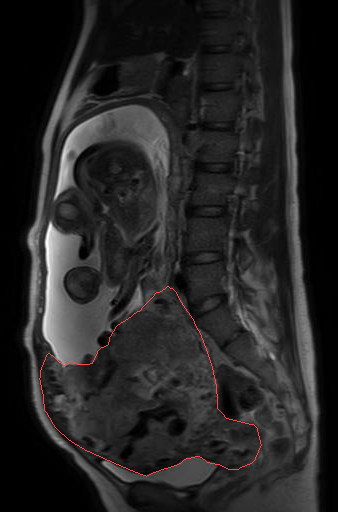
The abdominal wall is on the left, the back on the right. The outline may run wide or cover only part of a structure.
MRI of the pelvis in pregnancy, sagittal plane, single-shot fast spin echo, with an outline drawn in.
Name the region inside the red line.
The region of interest for placenta accreta. It is at most about 60% as thick as it is long.